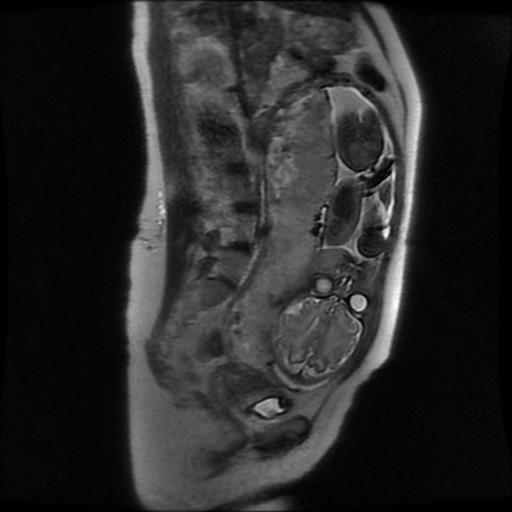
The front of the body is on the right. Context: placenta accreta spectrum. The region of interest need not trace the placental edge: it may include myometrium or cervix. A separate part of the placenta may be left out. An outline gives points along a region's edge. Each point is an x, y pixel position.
Placental MRI, sagittal, single-shot turbo spin echo (ssh-TSE).
Measurements: At its thickest the placenta accreta region of interest measures about 25% of its long extent.
Position of the placenta accreta region of interest: outline 305,81 283,95 267,119 263,217 254,255 226,312 230,358 213,371 215,391 228,405 246,405 279,386 269,359 270,302 309,252 334,177 328,101.